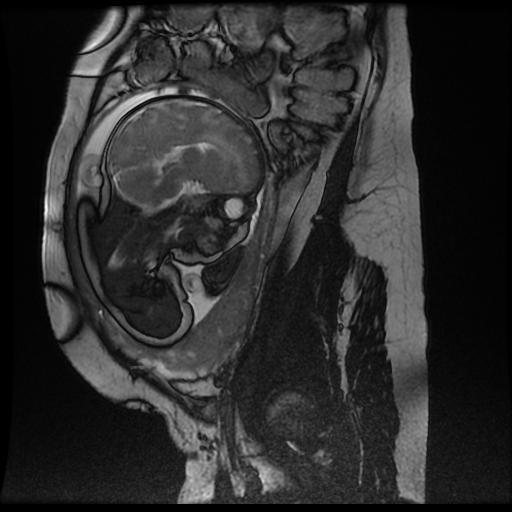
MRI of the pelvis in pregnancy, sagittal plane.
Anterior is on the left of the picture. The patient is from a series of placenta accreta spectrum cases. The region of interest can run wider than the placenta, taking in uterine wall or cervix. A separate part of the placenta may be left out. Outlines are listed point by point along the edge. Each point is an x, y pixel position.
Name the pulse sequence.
Balanced SSFP.
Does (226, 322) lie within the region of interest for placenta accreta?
Yes, it lies within the region.
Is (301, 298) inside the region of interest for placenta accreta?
No.
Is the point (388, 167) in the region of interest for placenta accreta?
No, it is outside.
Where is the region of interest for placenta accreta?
Region of interest for placenta accreta: outline (274, 175) (276, 201) (270, 240) (247, 328) (233, 361) (196, 379) (171, 380) (156, 375) (113, 339) (105, 319) (113, 332) (153, 348) (177, 341) (233, 277).